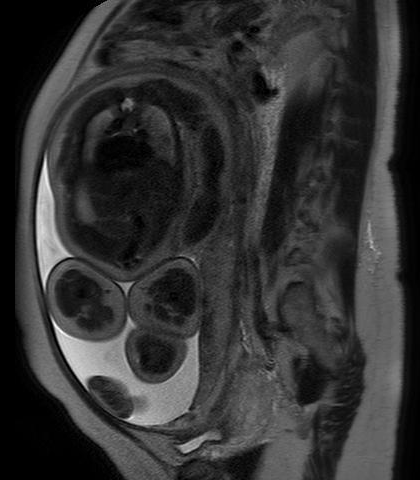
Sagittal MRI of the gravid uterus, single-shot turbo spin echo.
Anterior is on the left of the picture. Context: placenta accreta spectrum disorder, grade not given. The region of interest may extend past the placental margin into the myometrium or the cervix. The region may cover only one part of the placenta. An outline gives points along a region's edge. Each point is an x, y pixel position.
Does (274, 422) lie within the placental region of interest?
No, it is outside.
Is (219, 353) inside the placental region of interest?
Yes, it is inside.
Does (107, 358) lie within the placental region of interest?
No, it is outside.
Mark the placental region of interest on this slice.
Placental region of interest: outline 236,213 239,226 235,284 239,365 220,405 205,427 181,433 156,431 173,423 196,401 206,309 203,260.